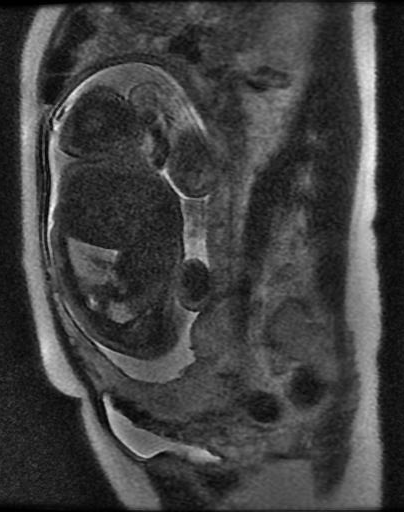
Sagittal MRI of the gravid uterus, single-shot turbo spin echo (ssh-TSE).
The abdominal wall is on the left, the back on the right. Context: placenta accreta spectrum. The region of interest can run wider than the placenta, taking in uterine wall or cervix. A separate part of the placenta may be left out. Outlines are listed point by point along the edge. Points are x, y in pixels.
Placenta accreta region of interest: outline 226,177 243,430 233,439 209,444 157,434 134,425 120,413 115,401 98,388 75,357 58,318 54,289 87,337 126,373 147,382 176,381 193,357 193,325 204,316 211,300 209,240 215,230 211,200.
The region spans about 50% of the picture's height. It fills about 7% of the picture.